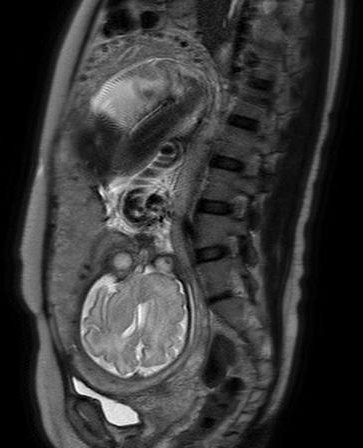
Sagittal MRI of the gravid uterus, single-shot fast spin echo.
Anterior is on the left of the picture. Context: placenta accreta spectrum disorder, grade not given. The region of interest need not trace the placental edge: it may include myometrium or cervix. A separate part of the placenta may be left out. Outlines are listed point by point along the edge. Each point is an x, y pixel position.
Position of the placental region of interest: outline (63, 124) (77, 171) (95, 193) (103, 226) (72, 296) (72, 337) (85, 359) (106, 372) (133, 380) (158, 376) (193, 355) (198, 362) (192, 390) (185, 410) (180, 413) (157, 411) (130, 397) (113, 397) (89, 385) (74, 368) (60, 338) (50, 304) (46, 268) (55, 204) (53, 157).
The region is at most about 15% as thick as it is long. It spans about 65% of the picture's height.